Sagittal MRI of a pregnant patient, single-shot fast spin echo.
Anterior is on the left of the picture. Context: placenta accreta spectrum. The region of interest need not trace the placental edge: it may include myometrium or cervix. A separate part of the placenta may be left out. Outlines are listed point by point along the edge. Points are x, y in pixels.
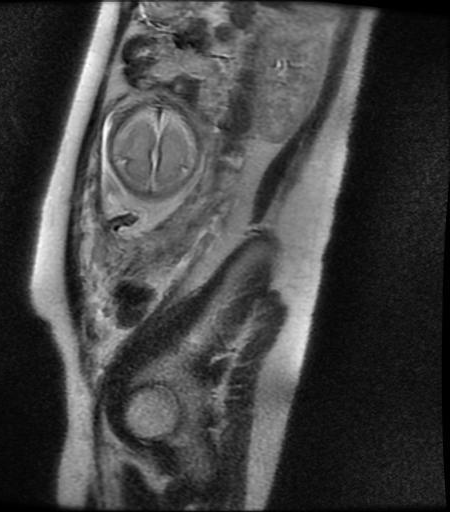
Position of the placental region of interest: outline (213, 168) (207, 198) (193, 231) (155, 269) (124, 275) (96, 262) (81, 240) (78, 207) (86, 218) (95, 219) (132, 238) (146, 240) (204, 182).
- From top to bottom the region covers roughly 20% of the picture.
- It is at most about 25% as thick as it is long.